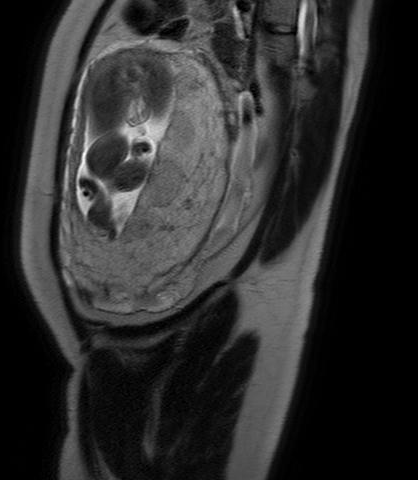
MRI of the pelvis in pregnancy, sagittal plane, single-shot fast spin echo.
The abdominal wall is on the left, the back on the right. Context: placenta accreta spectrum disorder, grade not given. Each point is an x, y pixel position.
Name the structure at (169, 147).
Placenta.
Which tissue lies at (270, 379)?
Subcutaneous fat.
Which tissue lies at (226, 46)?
Maternal bowel.
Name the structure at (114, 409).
Hip or thigh muscle.
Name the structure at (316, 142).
Paraspinal muscle.